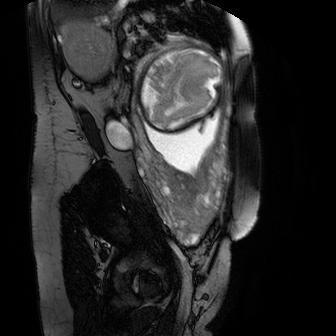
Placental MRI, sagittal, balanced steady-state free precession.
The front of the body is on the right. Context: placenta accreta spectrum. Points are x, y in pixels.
Position of the maternal bowel: (211, 28).
Position of the fetal brain: (150, 97).
Position of the amniotic fluid: (185, 148).
Position of the gluteal muscle: (69, 162).
Position of the placenta: (191, 185).
Position of the iliopsoas muscle: (145, 234).
Position of the hip or thigh muscle: (128, 315).